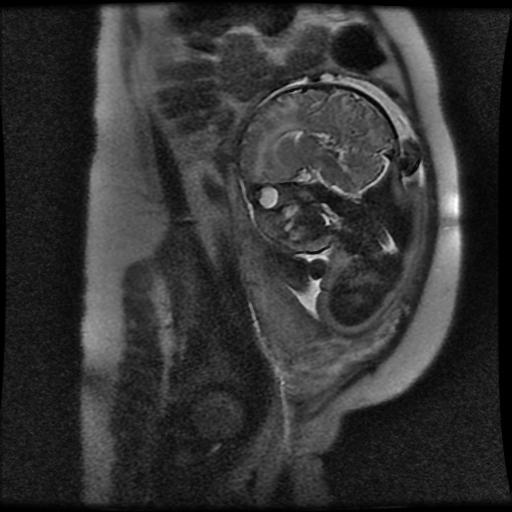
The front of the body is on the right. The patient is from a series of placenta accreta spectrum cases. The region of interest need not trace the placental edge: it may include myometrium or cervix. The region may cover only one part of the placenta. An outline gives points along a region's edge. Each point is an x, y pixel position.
Placental MRI, sagittal, single-shot TSE.
Placental region of interest: outline 228,168 233,222 246,287 281,373 297,400 328,383 374,348 379,323 365,336 338,341 293,298 258,240 238,177.
Measurements: The region spans about 45% of the picture's height.